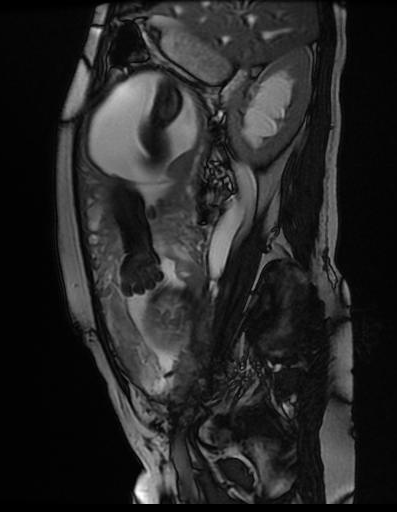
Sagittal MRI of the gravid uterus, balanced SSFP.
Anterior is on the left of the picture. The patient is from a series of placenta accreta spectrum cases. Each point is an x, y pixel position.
{"maternal liver": "(306, 30)", "maternal kidney": "(260, 122)", "amniotic fluid": "(114, 140)", "paraspinal muscle": "(299, 216)", "fetal limb": "(141, 274)", "iliopsoas muscle": "(239, 275)", "gluteal muscle": "(310, 384)", "hip bone": "(262, 420)"}